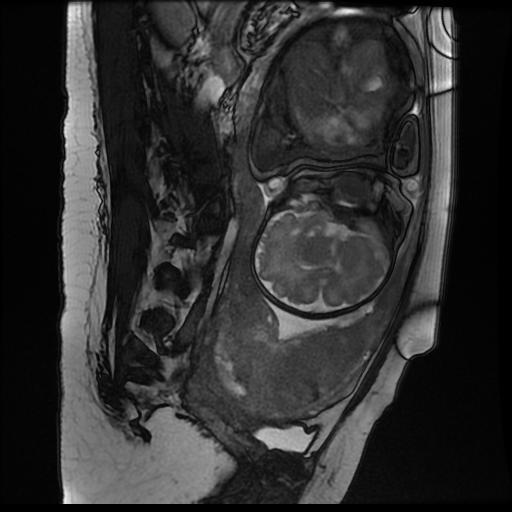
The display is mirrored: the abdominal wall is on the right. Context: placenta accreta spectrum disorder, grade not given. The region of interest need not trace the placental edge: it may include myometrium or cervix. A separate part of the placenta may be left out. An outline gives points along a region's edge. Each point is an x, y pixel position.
Sagittal MRI of a pregnant patient, balanced SSFP.
The placental region of interest takes up about 8% of the picture's area.
{"placental region of interest": "outline (241, 141) (231, 196) (236, 239) (188, 377) (194, 414) (217, 429) (233, 432) (259, 422) (310, 417) (351, 391) (395, 313) (418, 240) (418, 211) (413, 234) (384, 294) (361, 324) (302, 340) (277, 339) (276, 321) (245, 270) (248, 244) (263, 203)"}